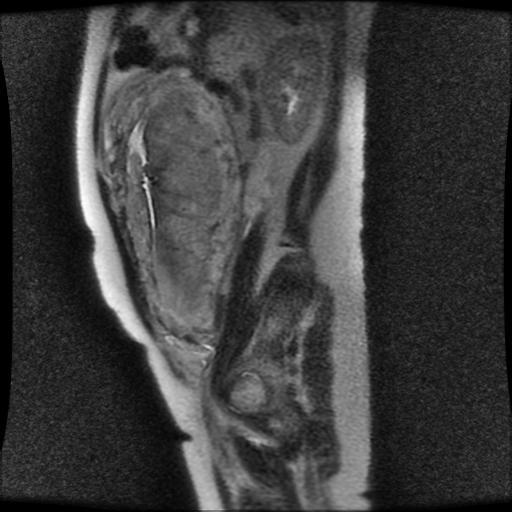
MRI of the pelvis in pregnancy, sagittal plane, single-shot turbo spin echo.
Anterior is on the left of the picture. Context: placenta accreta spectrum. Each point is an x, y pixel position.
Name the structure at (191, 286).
Placenta.
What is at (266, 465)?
Hip or thigh muscle.
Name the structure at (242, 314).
Iliopsoas muscle.
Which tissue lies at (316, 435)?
Gluteal muscle.
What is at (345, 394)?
Subcutaneous fat.